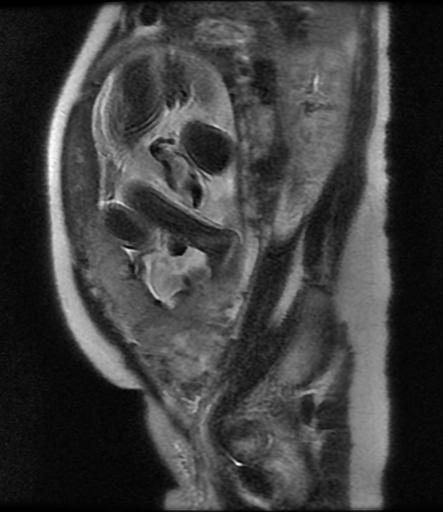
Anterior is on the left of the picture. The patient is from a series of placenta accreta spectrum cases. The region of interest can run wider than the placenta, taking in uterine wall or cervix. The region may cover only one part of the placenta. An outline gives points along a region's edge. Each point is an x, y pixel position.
Sagittal MRI of a pregnant patient, single-shot turbo spin echo.
Position of the placenta accreta region of interest: outline (93, 209) (136, 280) (171, 309) (183, 308) (209, 283) (232, 286) (252, 233) (253, 284) (231, 355) (210, 392) (183, 396) (159, 385) (111, 325) (86, 266) (83, 240).
The region fills about 6% of the picture.